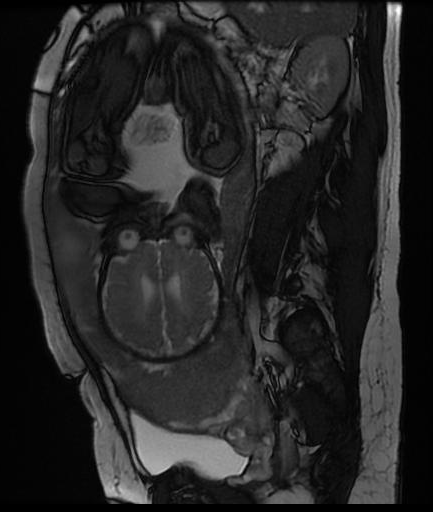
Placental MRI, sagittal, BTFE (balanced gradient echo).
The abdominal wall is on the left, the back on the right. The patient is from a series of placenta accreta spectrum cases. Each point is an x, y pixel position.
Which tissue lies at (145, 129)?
Umbilical cord.
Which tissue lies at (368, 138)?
Paraspinal muscle.
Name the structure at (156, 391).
Placenta.
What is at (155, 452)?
Maternal bladder.
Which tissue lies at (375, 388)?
Subcutaneous fat.